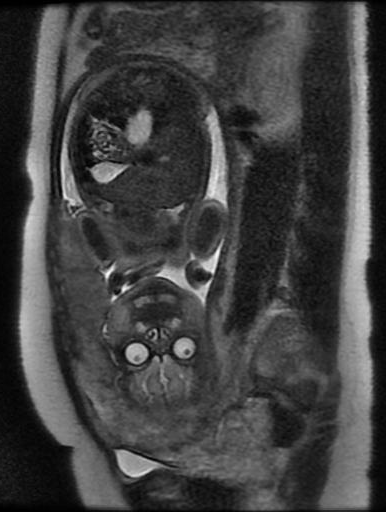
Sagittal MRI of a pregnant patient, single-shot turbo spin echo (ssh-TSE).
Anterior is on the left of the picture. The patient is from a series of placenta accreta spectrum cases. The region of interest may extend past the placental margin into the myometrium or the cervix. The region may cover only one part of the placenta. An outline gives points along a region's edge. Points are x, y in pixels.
Placenta accreta region of interest: outline (56, 205) (76, 224) (106, 288) (100, 341) (107, 378) (123, 406) (174, 419) (222, 386) (236, 388) (221, 417) (189, 446) (160, 454) (132, 450) (103, 424) (74, 364) (55, 299).
- The region takes up about 6% of the picture's area.
- At its thickest the region measures about 20% of its long extent.